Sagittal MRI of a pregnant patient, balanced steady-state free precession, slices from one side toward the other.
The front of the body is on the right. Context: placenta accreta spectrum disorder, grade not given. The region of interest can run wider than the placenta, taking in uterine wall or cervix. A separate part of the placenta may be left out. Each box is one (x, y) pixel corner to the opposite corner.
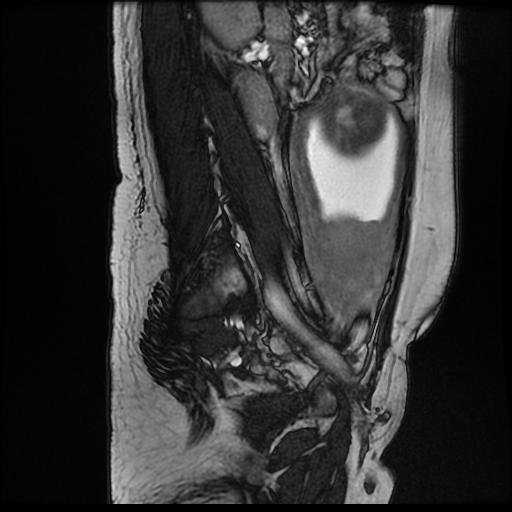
Image 1: region of interest for placenta accreta, box (300, 214) to (401, 321).
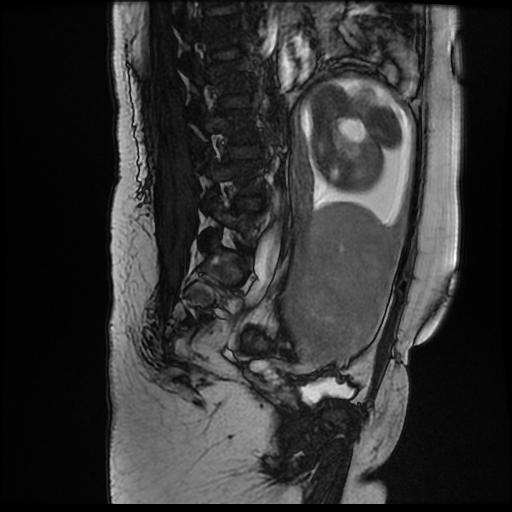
Image 2: region of interest, box (277, 201) to (406, 368).
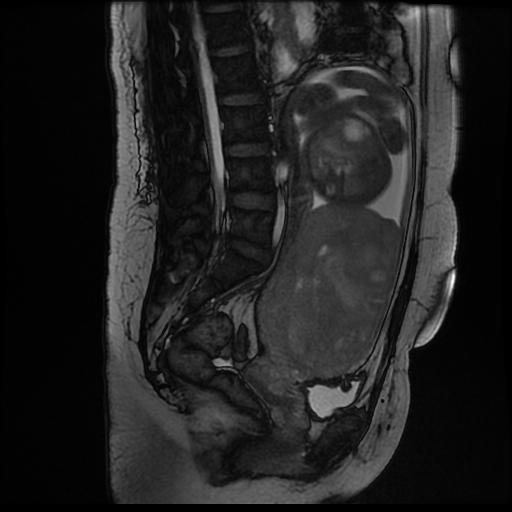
Image 3: region of interest, box (255, 206) to (406, 381).
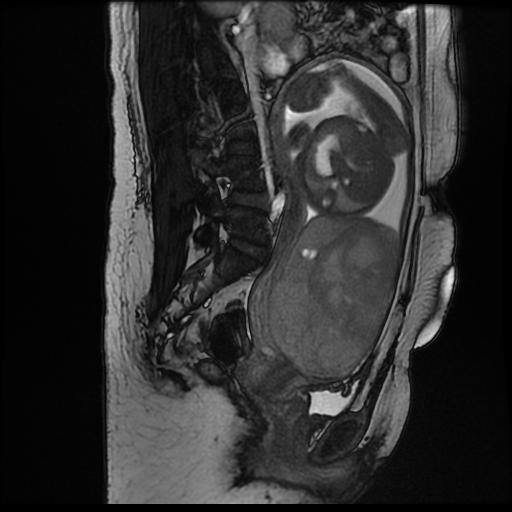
Image 4: region of interest, box (236, 215) to (400, 397).
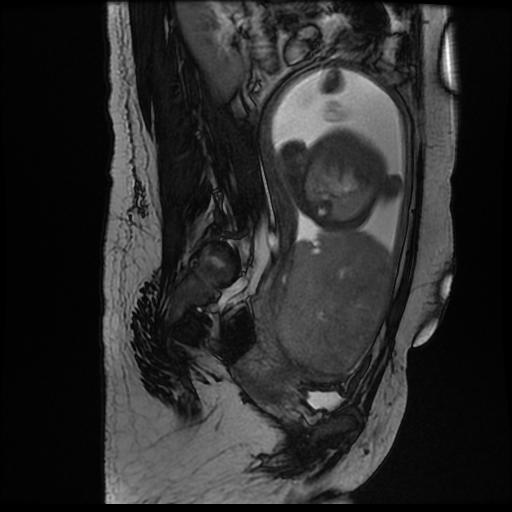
Image 5: region of interest, box (229, 233) to (397, 400).
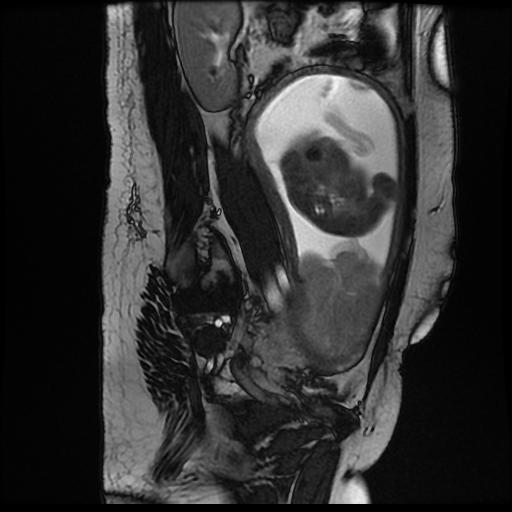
Image 6: region of interest, box (283, 253) to (388, 374).